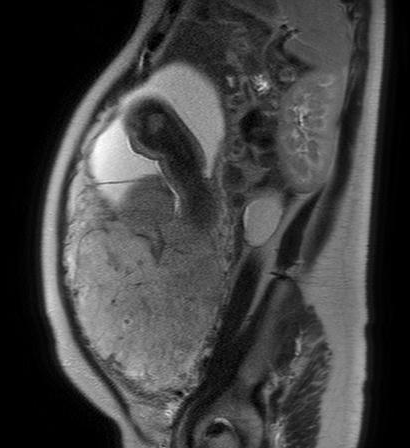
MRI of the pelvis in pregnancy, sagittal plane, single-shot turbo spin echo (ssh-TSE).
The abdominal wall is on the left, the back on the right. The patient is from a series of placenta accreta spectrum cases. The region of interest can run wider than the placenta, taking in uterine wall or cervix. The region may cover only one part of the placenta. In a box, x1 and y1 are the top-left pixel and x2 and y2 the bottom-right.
Position of the placenta accreta region of interest: box x1=67 y1=209 x2=231 y2=403.
Measurements: The region is at most about 65% as thick as it is long.